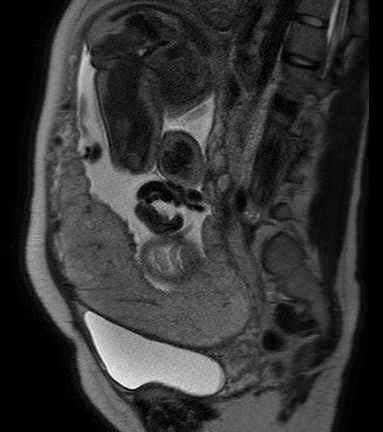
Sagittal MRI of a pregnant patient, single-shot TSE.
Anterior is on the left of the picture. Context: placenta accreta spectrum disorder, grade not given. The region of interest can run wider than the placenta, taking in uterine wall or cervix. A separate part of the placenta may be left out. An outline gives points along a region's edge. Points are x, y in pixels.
Position of the region of interest for placenta accreta: outline 77,155 91,195 128,229 134,269 165,293 183,287 208,261 204,231 207,217 215,219 252,300 244,327 206,350 169,345 92,311 68,288 51,252 49,201 55,177.
- The region takes up about 11% of the picture's area.
- It spans about 45% of the picture's height.